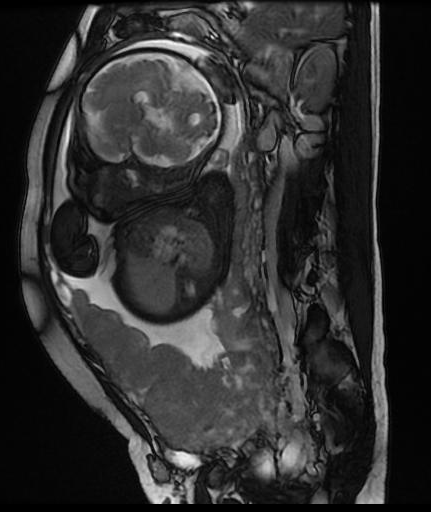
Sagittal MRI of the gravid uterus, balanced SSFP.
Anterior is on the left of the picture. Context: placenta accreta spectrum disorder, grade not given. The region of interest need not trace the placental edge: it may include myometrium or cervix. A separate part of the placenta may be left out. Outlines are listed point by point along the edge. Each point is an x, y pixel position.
The region of interest for placenta accreta takes up about 11% of the picture's area. It spans about 65% of the picture's height.
Position of the region of interest for placenta accreta: outline (248, 131) (263, 163) (263, 287) (282, 357) (287, 433) (282, 445) (270, 445) (264, 432) (241, 449) (179, 452) (109, 384) (70, 313) (70, 295) (77, 290) (100, 311) (113, 311) (119, 323) (141, 331) (148, 349) (172, 349) (194, 369) (219, 367) (230, 351) (215, 320) (228, 286) (238, 218) (231, 160).